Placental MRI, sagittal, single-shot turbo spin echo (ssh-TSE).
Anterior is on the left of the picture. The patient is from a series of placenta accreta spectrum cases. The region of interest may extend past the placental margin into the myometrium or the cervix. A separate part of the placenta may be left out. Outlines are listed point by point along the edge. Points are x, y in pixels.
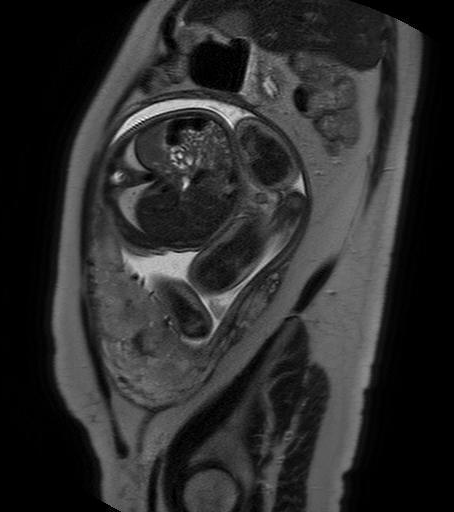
{"placental region of interest": "outline (99, 208) (122, 275) (147, 291) (176, 338) (202, 347) (231, 317) (228, 342) (196, 392) (177, 405) (155, 409) (132, 401) (110, 379) (95, 345) (85, 231)"}
From top to bottom the region covers roughly 40% of the picture. It fills about 5% of the picture.